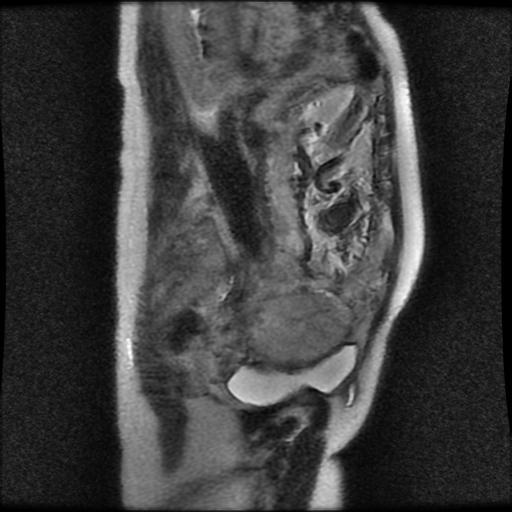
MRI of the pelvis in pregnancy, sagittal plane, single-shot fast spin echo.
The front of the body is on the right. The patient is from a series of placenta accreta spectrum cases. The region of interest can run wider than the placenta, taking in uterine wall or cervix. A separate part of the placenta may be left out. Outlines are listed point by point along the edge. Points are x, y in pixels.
The region of interest for placenta accreta takes up about 7% of the picture's area. It spans about 50% of the picture's height.
Region of interest for placenta accreta: outline 301,107 286,111 271,126 259,182 265,246 230,306 243,357 260,371 307,370 358,334 391,256 392,226 386,206 373,191 367,243 350,276 330,281 316,278 304,268 310,246 300,216 292,159 294,125.